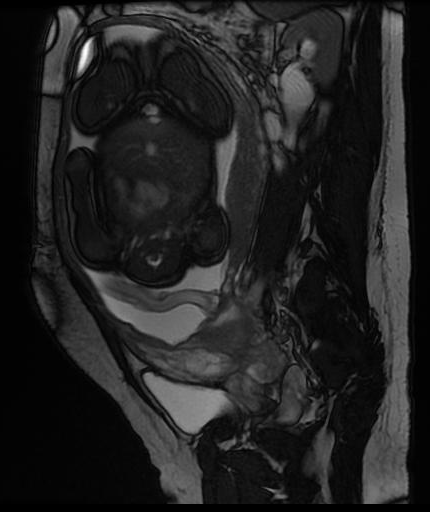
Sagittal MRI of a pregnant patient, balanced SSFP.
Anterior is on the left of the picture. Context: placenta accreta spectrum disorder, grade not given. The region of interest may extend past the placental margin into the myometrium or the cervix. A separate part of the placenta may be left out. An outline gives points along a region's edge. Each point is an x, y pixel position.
Position of the placenta accreta region of interest: outline 221,61 240,76 254,96 270,161 261,212 240,281 240,294 266,341 255,362 239,371 227,386 181,383 157,374 131,350 116,322 165,345 180,345 209,326 220,311 233,245 228,177 237,156 237,116 227,88 213,71 213,62.
The region spans about 65% of the picture's height.